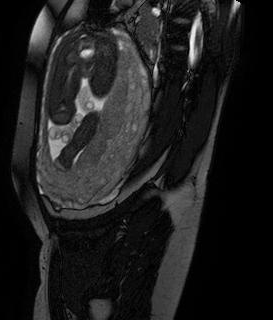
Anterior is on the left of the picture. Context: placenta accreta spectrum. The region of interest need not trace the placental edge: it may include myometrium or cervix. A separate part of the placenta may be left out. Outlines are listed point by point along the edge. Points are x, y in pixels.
MRI of the pelvis in pregnancy, sagittal plane, BTFE (balanced gradient echo).
Position of the placenta accreta region of interest: outline 123,29 138,46 152,85 152,110 136,158 112,202 84,209 57,207 46,196 42,181 50,165 69,170 96,134 115,85.
The region is at most about 25% as thick as it is long. It takes up about 10% of the picture's area.